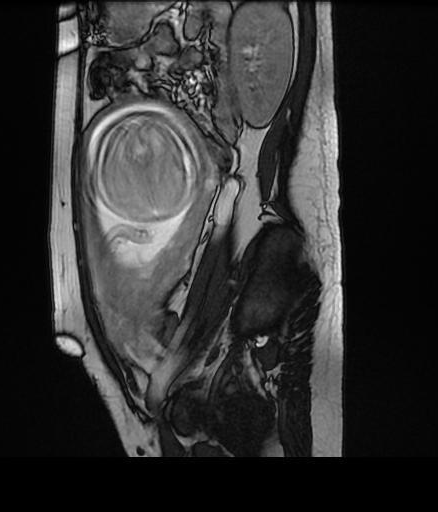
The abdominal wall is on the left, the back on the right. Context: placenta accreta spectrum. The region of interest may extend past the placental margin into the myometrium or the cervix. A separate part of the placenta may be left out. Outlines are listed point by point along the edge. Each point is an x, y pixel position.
Sagittal MRI of a pregnant patient, balanced steady-state free precession.
Placental region of interest: outline 210,190 214,193 189,267 180,284 159,301 153,344 141,355 120,354 107,333 95,292 88,250 88,207 115,258 130,270 146,273 174,243.
From top to bottom the region covers roughly 30% of the picture. It fills about 4% of the picture.